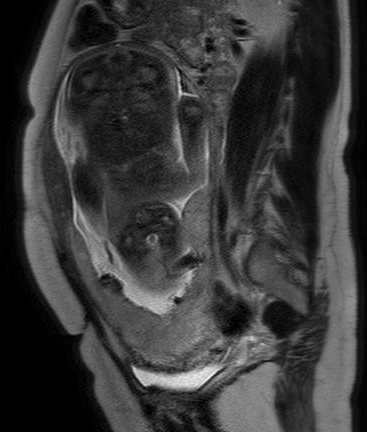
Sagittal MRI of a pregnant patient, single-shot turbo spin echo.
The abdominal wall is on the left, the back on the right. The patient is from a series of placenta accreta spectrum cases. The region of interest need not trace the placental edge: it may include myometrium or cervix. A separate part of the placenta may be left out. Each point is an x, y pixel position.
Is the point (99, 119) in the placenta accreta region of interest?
No, it lies outside the region.
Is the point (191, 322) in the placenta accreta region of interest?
Yes, it is inside.